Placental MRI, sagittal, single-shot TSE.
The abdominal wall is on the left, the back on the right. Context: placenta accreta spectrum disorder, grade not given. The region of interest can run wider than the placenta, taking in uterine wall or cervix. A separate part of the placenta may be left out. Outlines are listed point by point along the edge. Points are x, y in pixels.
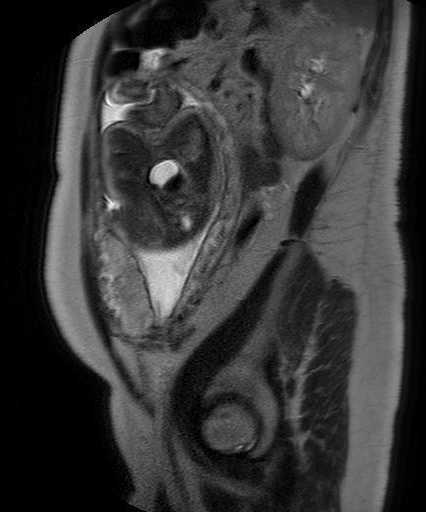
Region of interest for placenta accreta: outline 231,217 228,239 223,241 211,263 200,294 162,340 129,338 110,326 97,266 105,232 108,231 133,259 144,283 152,320 159,325 173,312 201,244.
- The region fills about 3% of the picture.
- From top to bottom the region covers roughly 25% of the picture.